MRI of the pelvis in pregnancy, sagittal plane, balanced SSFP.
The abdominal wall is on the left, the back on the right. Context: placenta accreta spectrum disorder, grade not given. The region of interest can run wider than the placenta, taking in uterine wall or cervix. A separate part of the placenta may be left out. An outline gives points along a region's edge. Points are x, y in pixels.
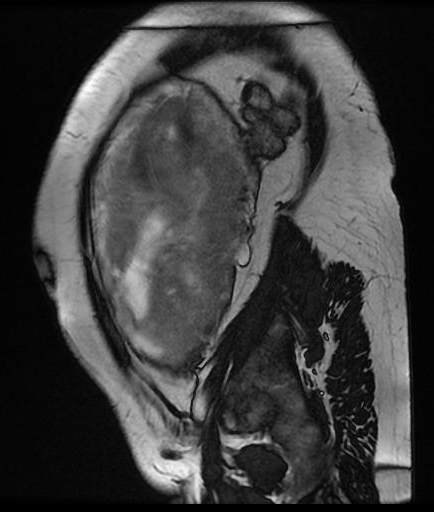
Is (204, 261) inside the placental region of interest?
Yes, it lies within the region.
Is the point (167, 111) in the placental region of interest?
No, it lies outside the region.
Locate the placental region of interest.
Placental region of interest: outline 196,124 239,134 252,165 254,200 230,287 193,368 167,371 139,356 114,318 92,223 94,175 132,142 128,165 146,208 123,258 121,283 127,309 140,319 146,316 146,288 173,239 189,238 209,219 214,187 193,156.